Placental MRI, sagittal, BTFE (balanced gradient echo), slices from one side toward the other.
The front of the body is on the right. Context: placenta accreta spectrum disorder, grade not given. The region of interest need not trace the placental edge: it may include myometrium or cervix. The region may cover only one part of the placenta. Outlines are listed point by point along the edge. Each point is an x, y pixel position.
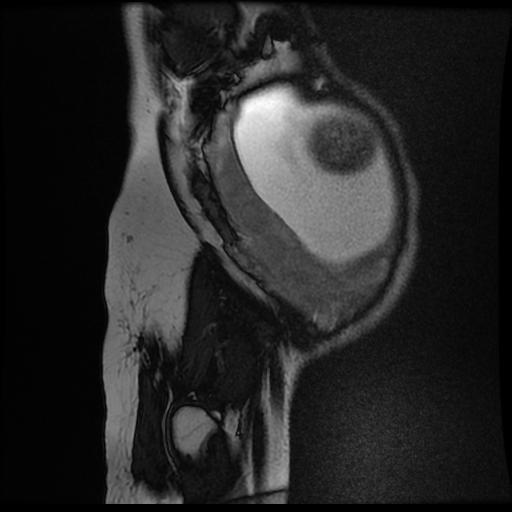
Image 1: placental region of interest, outline 229,100 204,142 204,159 236,239 227,249 268,293 333,331 386,288 400,257 401,231 397,224 379,249 363,257 331,265 314,258 246,183 230,139.
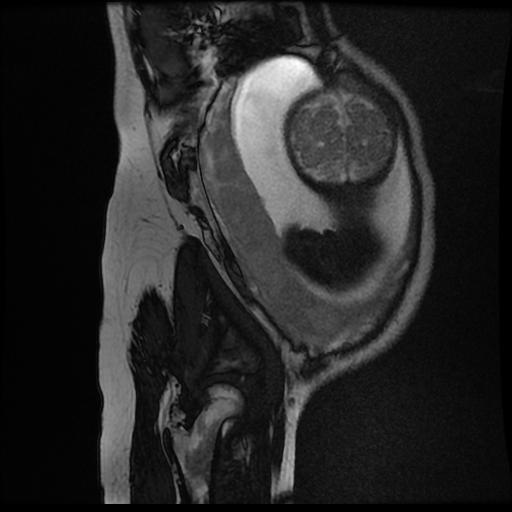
Image 2: region of interest, outline 230,80 222,83 202,123 199,167 219,228 245,281 296,350 303,345 307,353 315,355 374,334 400,303 413,270 410,233 398,264 381,288 362,301 327,302 308,291 286,265 234,149 228,128.
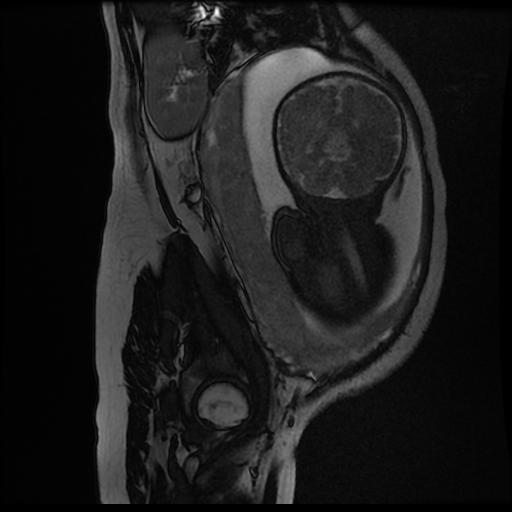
Image 3: region of interest, outline 235,73 217,89 202,126 199,159 206,200 256,322 281,364 306,377 341,373 385,350 409,306 410,285 393,308 346,339 319,338 308,329 259,221 242,142 240,86.
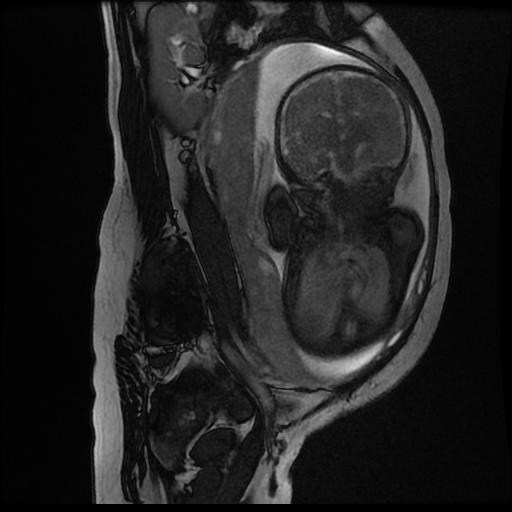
Image 4: region of interest, outline 256,58 238,66 222,86 207,117 207,153 245,284 256,351 266,373 279,387 314,389 324,386 302,364 285,330 273,259 245,234 243,209 252,179 250,136 259,73.
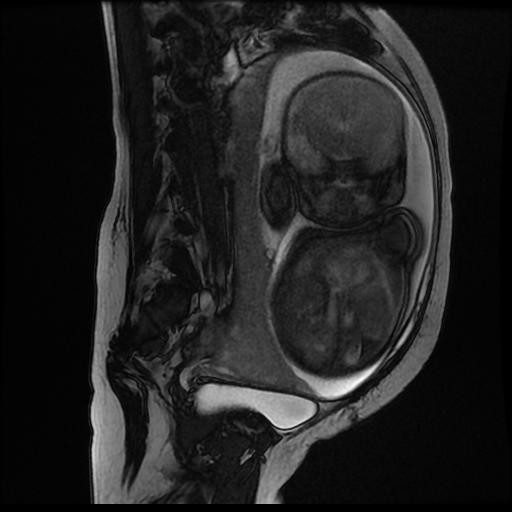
Image 5: region of interest, outline 273,53 246,71 227,96 233,285 212,374 226,382 315,398 280,358 263,313 261,290 270,255 262,245 256,222 257,143.
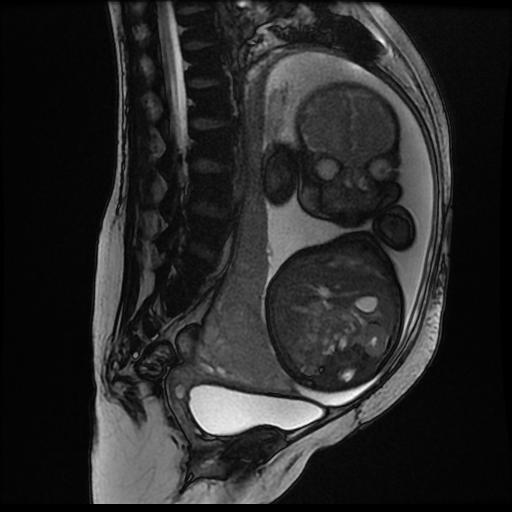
Image 6: region of interest, outline 260,80 246,92 244,98 247,121 246,180 225,279 198,343 188,357 166,376 165,392 170,402 180,403 191,384 206,380 214,385 227,385 239,390 293,393 271,354 263,331 259,307 265,278 265,225 259,153.
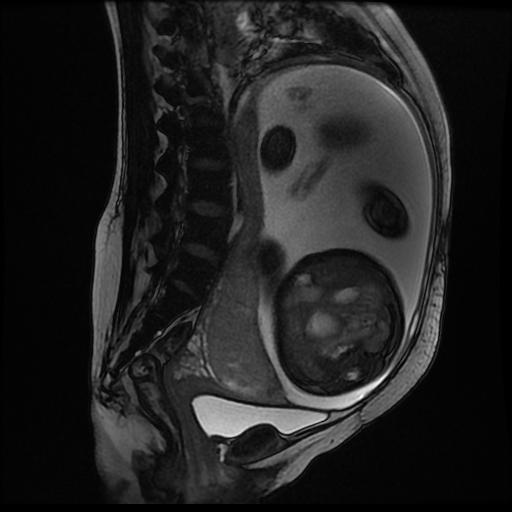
Image 7: region of interest, outline 254,83 245,85 236,102 230,131 245,207 244,227 191,337 164,367 167,392 179,403 210,394 286,404 259,340 256,286 246,258 262,214 254,157.
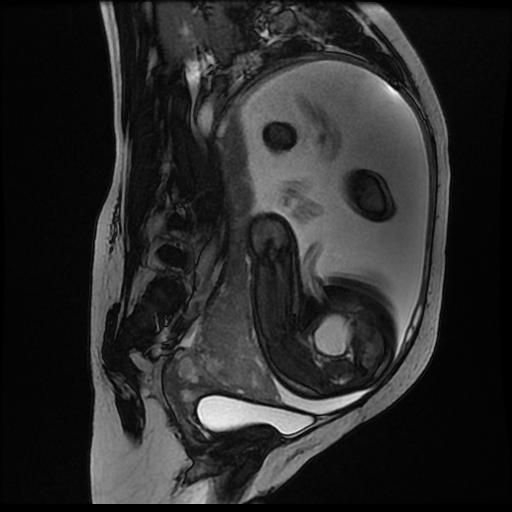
Image 8: region of interest, outline 229,104 214,141 224,172 229,233 224,268 199,325 197,342 177,348 163,375 172,406 184,413 208,392 282,405 249,338 244,243 252,188 235,112.
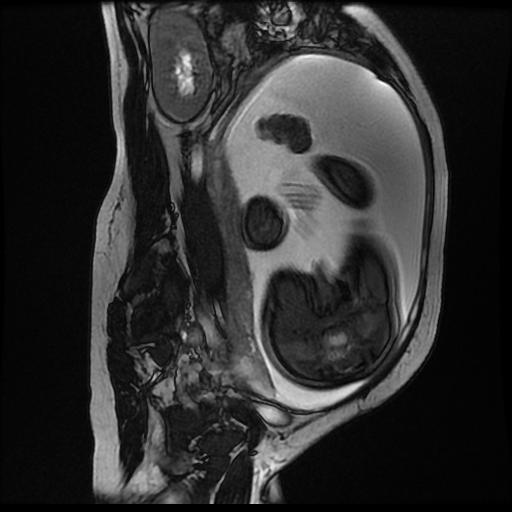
Image 9: region of interest, outline 210,133 205,139 206,188 221,222 227,261 227,335 232,380 244,392 276,401 275,388 253,344 250,291 239,239 235,194 219,146.
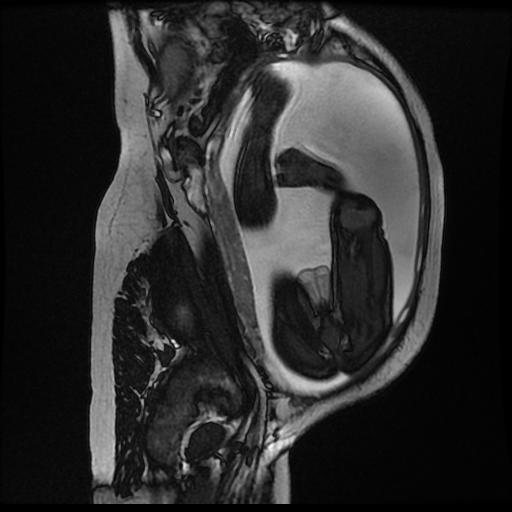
Image 10: region of interest, outline 225,122 218,124 207,139 204,178 207,210 240,323 261,362 263,344 258,334 250,280 230,203 218,169 217,154.